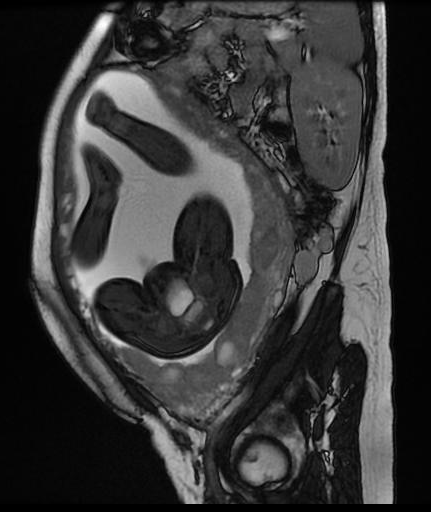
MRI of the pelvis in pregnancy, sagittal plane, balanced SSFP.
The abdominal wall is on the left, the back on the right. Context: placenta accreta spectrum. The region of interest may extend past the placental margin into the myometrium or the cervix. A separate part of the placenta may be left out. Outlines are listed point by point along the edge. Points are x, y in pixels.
Placental region of interest: outline 156,76 167,76 195,97 276,180 293,246 282,300 257,353 238,390 203,424 186,423 166,410 123,371 116,350 134,349 160,367 190,369 211,358 255,276 251,247 254,191 238,160 176,117 160,94.
Measurements: At its thickest the region measures about 15% of its long extent. From top to bottom the region covers roughly 70% of the picture.